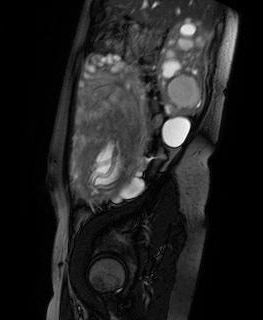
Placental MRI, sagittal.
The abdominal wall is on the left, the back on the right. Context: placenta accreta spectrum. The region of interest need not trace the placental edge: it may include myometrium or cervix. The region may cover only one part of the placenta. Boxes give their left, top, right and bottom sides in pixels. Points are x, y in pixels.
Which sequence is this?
BTFE (balanced gradient echo).
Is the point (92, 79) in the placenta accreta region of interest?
No.
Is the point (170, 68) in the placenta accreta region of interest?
No, it is outside.
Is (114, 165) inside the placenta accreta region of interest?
Yes, it is inside.
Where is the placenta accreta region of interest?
Placenta accreta region of interest: box left=70, top=108, right=144, bottom=203.